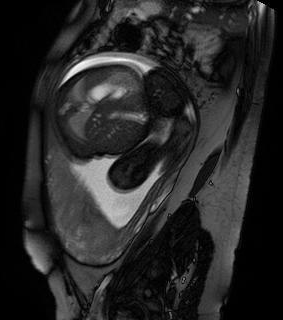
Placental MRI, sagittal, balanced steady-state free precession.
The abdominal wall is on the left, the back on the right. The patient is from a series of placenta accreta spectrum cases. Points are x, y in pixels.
Fetal limb: (160, 89).
Iliopsoas muscle: (211, 105).
Amniotic fluid: (94, 173).
Gluteal muscle: (221, 198).
Placenta: (88, 215).